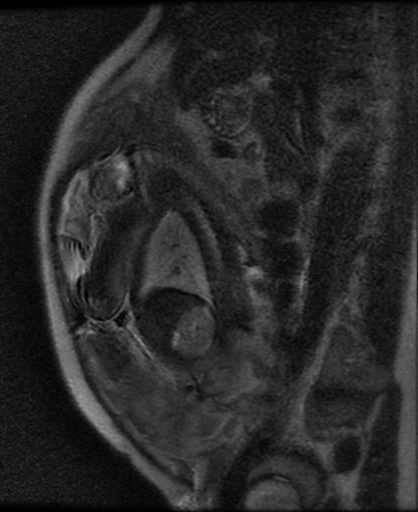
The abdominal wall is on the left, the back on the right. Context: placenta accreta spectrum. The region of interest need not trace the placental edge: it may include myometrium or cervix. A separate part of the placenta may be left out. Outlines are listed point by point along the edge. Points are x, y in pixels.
MRI of the pelvis in pregnancy, sagittal plane, single-shot turbo spin echo.
Position of the region of interest for placenta accreta: outline 274,311 284,351 283,402 261,438 235,459 171,460 150,447 100,395 82,357 88,334 115,326 176,387 196,393 232,368.
- The region spans about 30% of the picture's height.
- It fills about 8% of the picture.